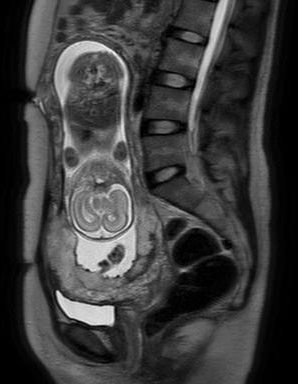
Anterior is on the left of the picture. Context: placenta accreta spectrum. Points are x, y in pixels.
Placental MRI, sagittal, single-shot turbo spin echo (ssh-TSE).
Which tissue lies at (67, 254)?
Placenta.
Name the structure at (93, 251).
Amniotic fluid.
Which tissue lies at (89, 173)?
Fetal face or neck.
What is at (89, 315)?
Maternal bladder.